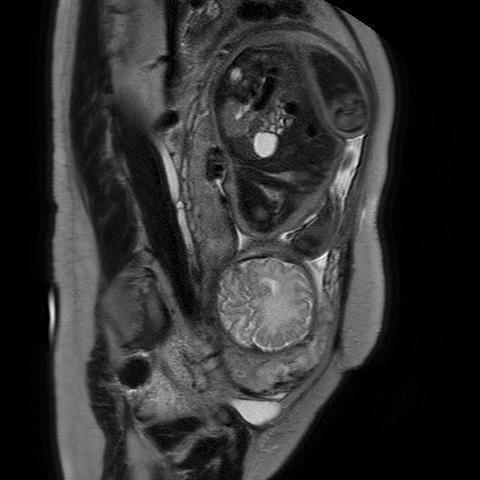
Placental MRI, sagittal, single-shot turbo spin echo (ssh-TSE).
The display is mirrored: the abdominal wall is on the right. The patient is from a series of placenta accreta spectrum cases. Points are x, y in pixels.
{"paraspinal muscle": "(91, 76) and (111, 212)", "fetal trunk": "(293, 85)", "iliopsoas muscle": "(159, 217)", "fetal brain": "(278, 309)", "subcutaneous fat": "(81, 337) and (81, 429)"}